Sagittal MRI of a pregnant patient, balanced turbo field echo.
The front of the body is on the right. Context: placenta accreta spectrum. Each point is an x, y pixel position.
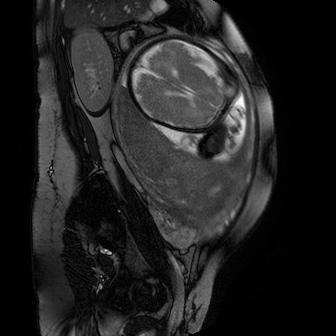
Fetal brain: (172, 53), (203, 61), (207, 94) and (179, 114).
Placenta: (198, 168).
Iliopsoas muscle: (136, 261).
Gluteal muscle: (86, 299).